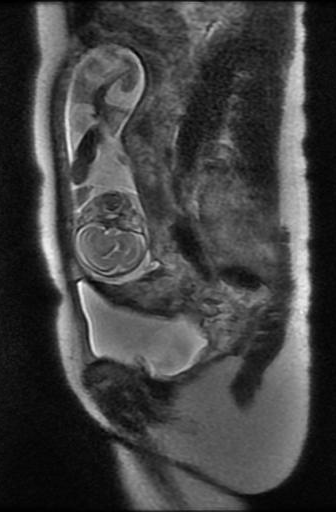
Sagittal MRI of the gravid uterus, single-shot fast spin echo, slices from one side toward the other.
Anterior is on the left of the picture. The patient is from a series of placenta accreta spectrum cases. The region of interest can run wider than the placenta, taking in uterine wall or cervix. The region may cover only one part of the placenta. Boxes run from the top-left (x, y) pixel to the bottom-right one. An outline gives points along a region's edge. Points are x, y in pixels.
Image 1: placenta accreta region of interest, outline 149,212 196,273 195,298 184,310 167,319 130,307 115,306 85,276 116,285 151,274 159,262 150,250.
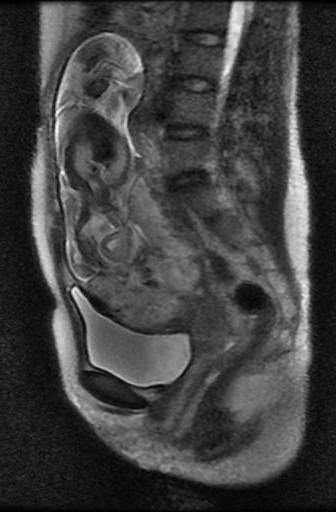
Image 2: region of interest, outline 147,169 205,243 214,274 245,321 237,342 201,351 183,330 148,332 126,324 84,291 88,280 106,270 130,266 142,247 142,233 130,221 128,191.
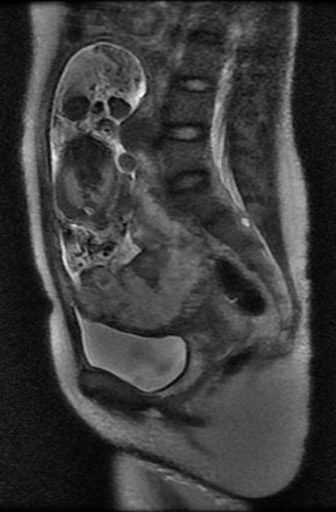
Image 3: region of interest, outline 140,178 193,219 220,298 250,321 244,340 218,357 208,355 192,334 144,336 89,321 73,298 82,271 99,266 115,274 141,252 130,212.
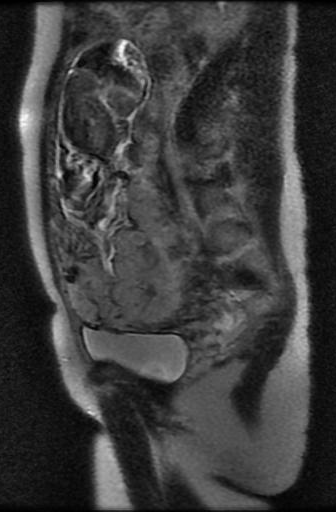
Image 4: region of interest, outline 160,138 165,176 206,266 240,304 242,326 208,347 175,331 88,323 71,306 60,276 58,221 87,239 95,260 113,269 113,230 136,225 127,213 129,179.
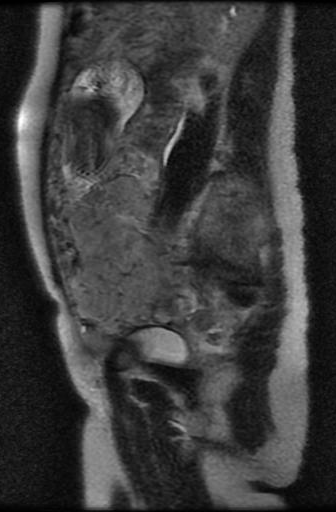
Image 5: region of interest, box (42, 177) to (195, 335).
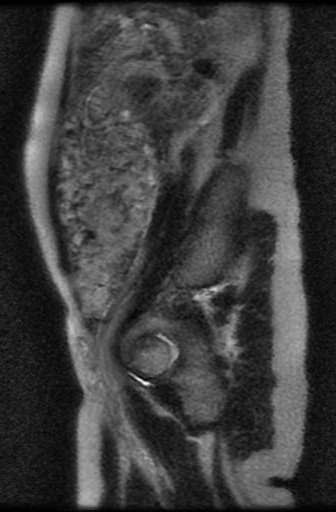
Image 6: region of interest, box (55, 157) to (149, 313).
The region is largest on image 4.